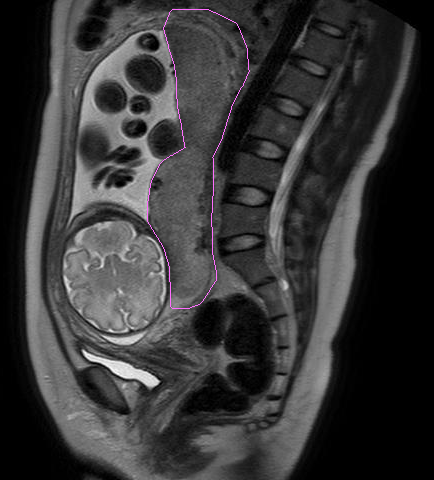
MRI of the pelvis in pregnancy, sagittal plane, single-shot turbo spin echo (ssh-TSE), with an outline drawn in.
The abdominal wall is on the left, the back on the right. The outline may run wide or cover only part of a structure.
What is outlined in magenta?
The region of interest for placenta accreta. It is at most about 25% as thick as it is long.